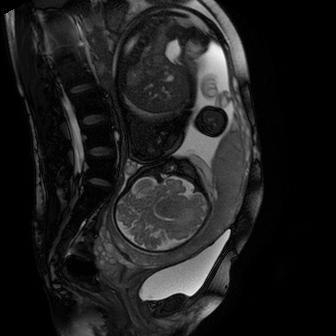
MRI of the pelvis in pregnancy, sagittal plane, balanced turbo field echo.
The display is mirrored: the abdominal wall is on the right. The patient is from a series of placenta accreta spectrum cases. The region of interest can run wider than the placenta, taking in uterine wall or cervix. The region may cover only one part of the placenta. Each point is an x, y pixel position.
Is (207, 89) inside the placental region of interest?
No, it lies outside the region.
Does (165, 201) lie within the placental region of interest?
No, it is outside.
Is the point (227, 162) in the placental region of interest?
Yes, it lies within the region.